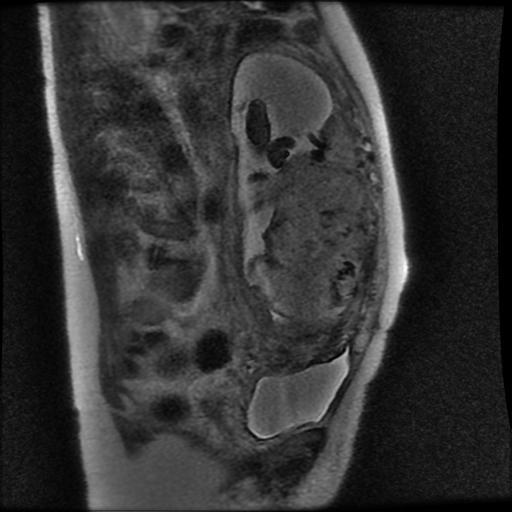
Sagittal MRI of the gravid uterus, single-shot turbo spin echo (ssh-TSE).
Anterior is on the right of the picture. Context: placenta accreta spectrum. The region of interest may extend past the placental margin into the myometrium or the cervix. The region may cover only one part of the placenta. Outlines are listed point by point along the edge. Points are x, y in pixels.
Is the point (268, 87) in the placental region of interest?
No, it lies outside the region.
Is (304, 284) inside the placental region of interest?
Yes, it lies within the region.
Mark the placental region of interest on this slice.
Placental region of interest: outline 310,157 299,157 284,173 266,251 252,261 249,278 265,305 291,320 286,349 292,364 340,353 368,289 379,236 364,172.